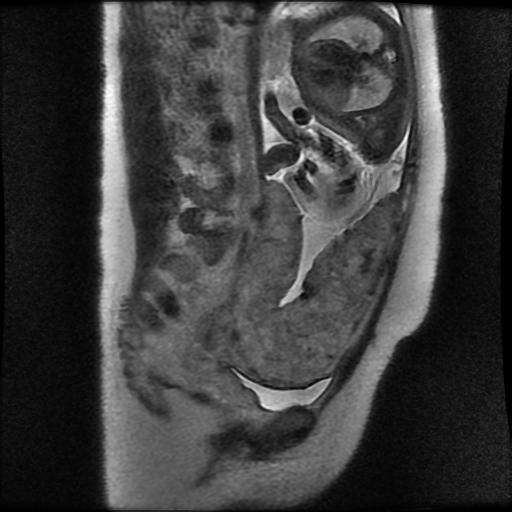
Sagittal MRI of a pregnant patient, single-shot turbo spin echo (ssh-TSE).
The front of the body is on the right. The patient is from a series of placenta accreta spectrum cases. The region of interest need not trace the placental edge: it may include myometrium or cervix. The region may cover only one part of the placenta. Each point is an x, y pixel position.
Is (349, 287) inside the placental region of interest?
Yes, it lies within the region.
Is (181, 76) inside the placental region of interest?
No, it lies outside the region.
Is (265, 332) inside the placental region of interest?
Yes.